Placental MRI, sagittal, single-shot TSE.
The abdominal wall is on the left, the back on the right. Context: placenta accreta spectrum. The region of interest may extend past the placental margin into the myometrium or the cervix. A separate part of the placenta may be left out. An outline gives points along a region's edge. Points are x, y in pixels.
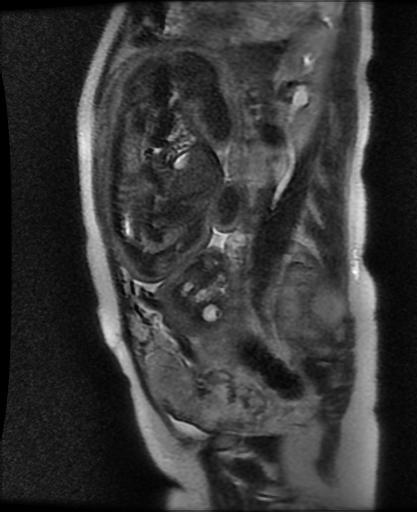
Position of the placental region of interest: outline 233,270 243,282 240,367 260,373 267,385 260,433 211,430 162,412 141,360 152,323 186,366 201,365 203,339 224,318.
Measurements: The region spans about 30% of the picture's height. It takes up about 5% of the picture's area.